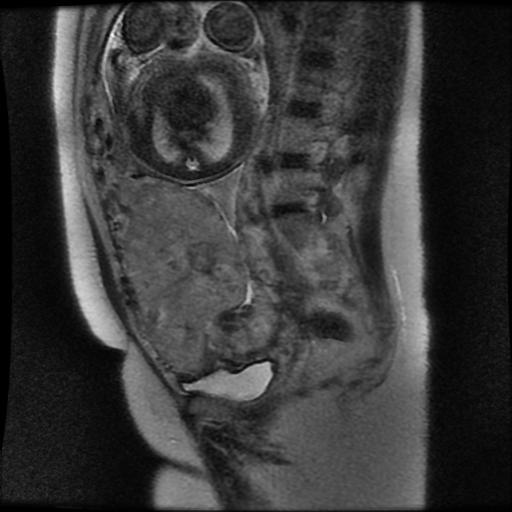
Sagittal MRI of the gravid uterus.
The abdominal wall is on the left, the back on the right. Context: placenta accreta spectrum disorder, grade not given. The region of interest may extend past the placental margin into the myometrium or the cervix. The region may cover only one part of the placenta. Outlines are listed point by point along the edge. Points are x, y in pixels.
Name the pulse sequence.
Single-shot turbo spin echo (ssh-TSE).
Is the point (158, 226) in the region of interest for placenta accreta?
Yes.
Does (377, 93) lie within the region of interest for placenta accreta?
No.
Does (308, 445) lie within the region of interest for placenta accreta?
No.
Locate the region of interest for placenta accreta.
Region of interest for placenta accreta: outline (271, 107) (260, 190) (290, 287) (290, 335) (277, 356) (238, 371) (177, 376) (138, 329) (95, 179) (138, 174) (205, 195) (223, 217) (243, 264) (244, 297) (236, 307) (244, 311) (252, 281) (236, 233) (238, 196).